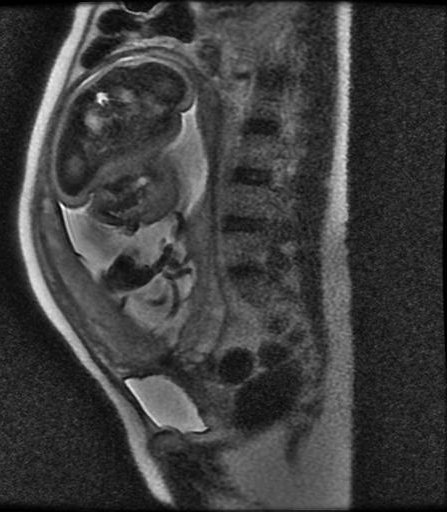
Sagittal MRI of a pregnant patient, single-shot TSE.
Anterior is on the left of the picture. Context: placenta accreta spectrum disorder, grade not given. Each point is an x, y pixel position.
Position of the maternal vertebral body: (275, 232).
Position of the subcutaneous fat: (335, 274) and (332, 434).
Position of the placenta: (132, 335).
Position of the cervix: (171, 362).
Position of the rectum or sigmoid colon: (271, 397).
Position of the maternal bladder: (179, 412).